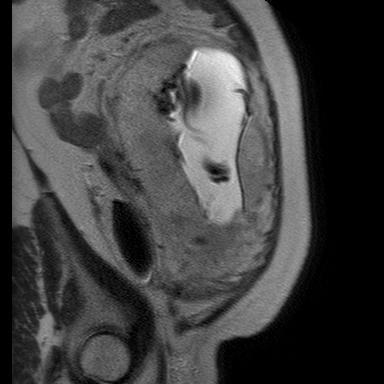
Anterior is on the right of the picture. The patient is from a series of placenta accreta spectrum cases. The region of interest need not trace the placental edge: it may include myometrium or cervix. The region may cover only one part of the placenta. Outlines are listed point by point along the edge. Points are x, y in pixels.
Sagittal MRI of a pregnant patient, single-shot turbo spin echo.
Placental region of interest: outline 180,35 137,50 114,69 100,93 103,118 145,196 161,276 171,291 197,298 225,293 257,274 272,247 279,187 274,134 256,112 238,148 244,213 237,211 226,228 201,215 155,105 186,55 188,44.
Measurements: The region spans about 70% of the picture's height.